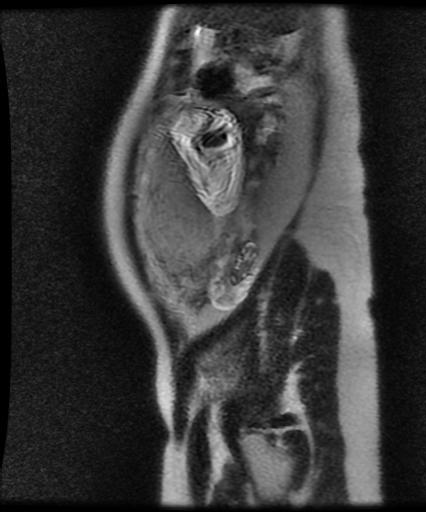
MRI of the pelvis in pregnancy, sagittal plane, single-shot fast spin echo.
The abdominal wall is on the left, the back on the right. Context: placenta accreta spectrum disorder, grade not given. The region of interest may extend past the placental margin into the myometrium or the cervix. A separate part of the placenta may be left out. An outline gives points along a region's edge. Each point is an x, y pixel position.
Position of the placental region of interest: outline (162, 136) (215, 217) (249, 209) (247, 231) (214, 260) (204, 293) (187, 296) (153, 250) (143, 182).
At its thickest the region measures about 45% of its long extent.